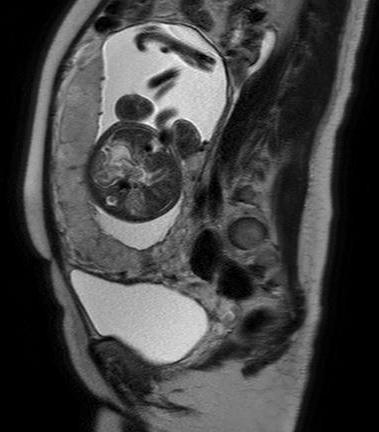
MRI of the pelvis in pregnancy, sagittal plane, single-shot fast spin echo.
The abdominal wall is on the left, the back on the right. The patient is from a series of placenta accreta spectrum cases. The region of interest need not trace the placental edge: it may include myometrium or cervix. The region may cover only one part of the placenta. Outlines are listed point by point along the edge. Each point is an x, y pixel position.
Region of interest for placenta accreta: outline 99,43 99,108 93,112 94,137 81,164 85,214 106,238 147,249 167,238 189,200 193,236 177,287 120,283 74,271 60,253 47,176 50,104 68,61.
- The region takes up about 8% of the picture's area.